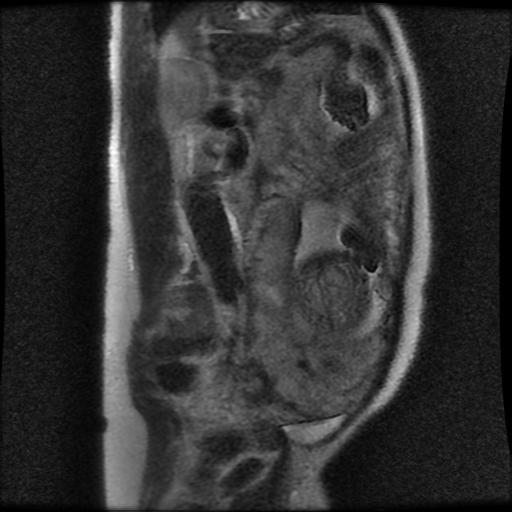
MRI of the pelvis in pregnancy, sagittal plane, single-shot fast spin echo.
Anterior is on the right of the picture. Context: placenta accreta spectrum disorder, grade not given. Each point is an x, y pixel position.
Paraspinal muscle: (142, 103), (152, 168) and (154, 225).
Fetal limb: (368, 252).
Placenta: (283, 366).
Gluteal muscle: (163, 423).